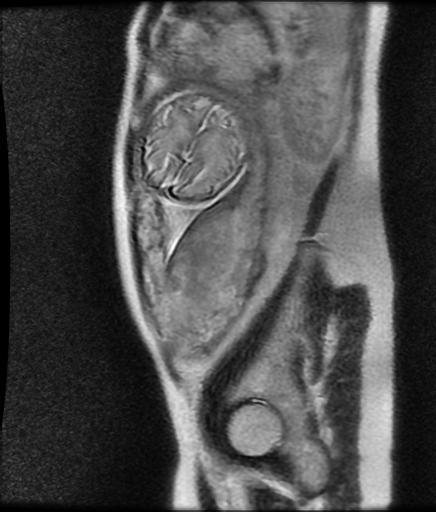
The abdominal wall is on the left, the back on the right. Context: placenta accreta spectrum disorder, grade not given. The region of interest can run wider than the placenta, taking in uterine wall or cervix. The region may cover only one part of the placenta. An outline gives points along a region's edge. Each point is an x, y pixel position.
Placental MRI, sagittal, single-shot fast spin echo.
Position of the placental region of interest: outline 254,169 266,175 243,304 206,355 182,353 162,336 149,301 191,223.
The region is at most about 40% as thick as it is long. From top to bottom the region covers roughly 35% of the picture.